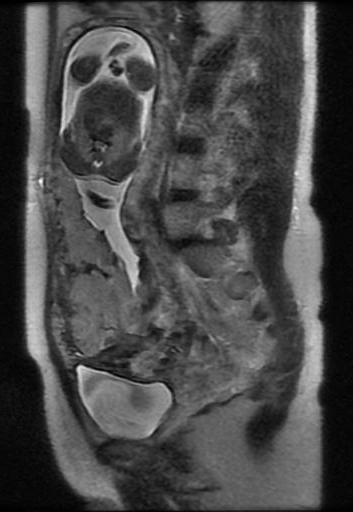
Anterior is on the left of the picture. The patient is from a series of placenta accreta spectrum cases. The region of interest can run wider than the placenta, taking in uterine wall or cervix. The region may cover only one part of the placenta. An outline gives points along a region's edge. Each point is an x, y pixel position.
Placental MRI, sagittal, single-shot turbo spin echo (ssh-TSE).
Position of the placenta accreta region of interest: outline 158,87 177,105 163,163 160,220 183,300 221,354 220,377 192,387 126,378 76,361 58,340 50,310 44,187 50,161 68,172 83,213 120,258 130,294 137,291 137,259 121,218.
The region fills about 14% of the picture.